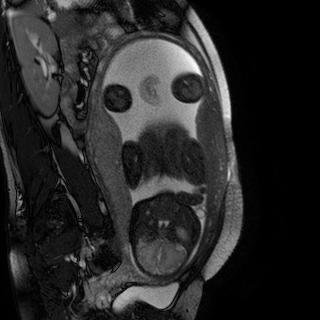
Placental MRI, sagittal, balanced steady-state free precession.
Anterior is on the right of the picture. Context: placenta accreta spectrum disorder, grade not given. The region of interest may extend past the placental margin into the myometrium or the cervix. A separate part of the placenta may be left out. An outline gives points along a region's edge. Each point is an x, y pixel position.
{"region of interest for placenta accreta": "outline 90,97 86,128 87,155 116,230 122,257 113,271 100,277 100,285 113,293 148,281 134,270 128,254 127,228 131,199 122,181 120,134 105,110"}
The region takes up about 4% of the picture's area. It is at most about 20% as thick as it is long.